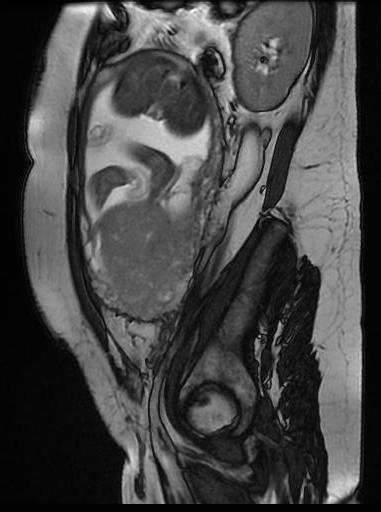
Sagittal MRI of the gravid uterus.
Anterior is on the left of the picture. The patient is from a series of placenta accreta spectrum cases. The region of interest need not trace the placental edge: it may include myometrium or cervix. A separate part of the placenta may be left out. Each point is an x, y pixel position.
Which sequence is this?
Balanced turbo field echo.
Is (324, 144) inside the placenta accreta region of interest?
No, it lies outside the region.
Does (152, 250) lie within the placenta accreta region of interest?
Yes, it is inside.